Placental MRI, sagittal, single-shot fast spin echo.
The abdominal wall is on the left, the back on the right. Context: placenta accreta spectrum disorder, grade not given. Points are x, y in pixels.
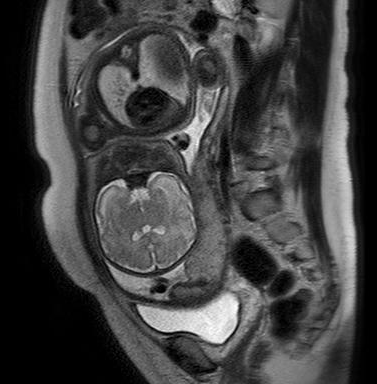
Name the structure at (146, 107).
Fetal trunk.
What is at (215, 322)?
Maternal bladder.
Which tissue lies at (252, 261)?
Rectum or sigmoid colon.
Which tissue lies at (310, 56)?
Paraspinal muscle.
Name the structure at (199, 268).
Placenta.